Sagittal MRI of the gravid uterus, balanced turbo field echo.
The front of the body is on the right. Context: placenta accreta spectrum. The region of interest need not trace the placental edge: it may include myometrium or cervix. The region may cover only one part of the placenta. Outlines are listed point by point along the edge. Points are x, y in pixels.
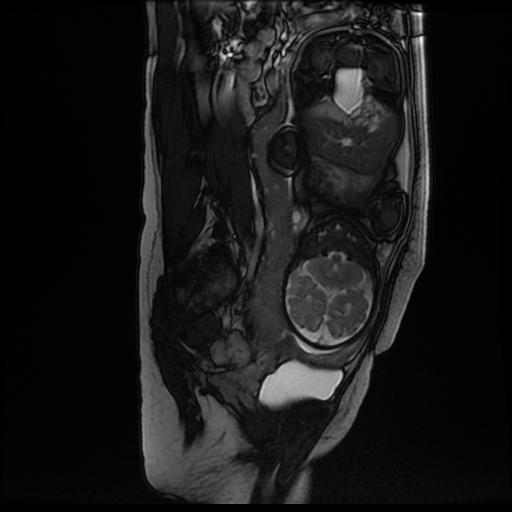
Measurements: At its thickest the placental region of interest measures about 10% of its long extent.
Placental region of interest: outline 284,87 262,114 253,132 267,222 253,295 254,355 239,368 224,372 231,382 251,389 282,361 294,355 319,366 342,366 353,359 361,347 308,354 294,342 281,314 278,288 292,246 288,194 285,180 265,164 264,143 268,131 286,117.